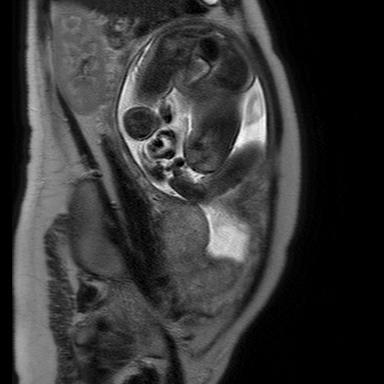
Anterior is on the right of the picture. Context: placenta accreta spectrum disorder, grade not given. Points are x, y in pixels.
Sagittal MRI of a pregnant patient, single-shot turbo spin echo.
Fetal limb: (233, 75).
Amniotic fluid: (253, 130).
Subcutaneous fat: (52, 195), (36, 303) and (43, 348).
Iliopsoas muscle: (128, 235).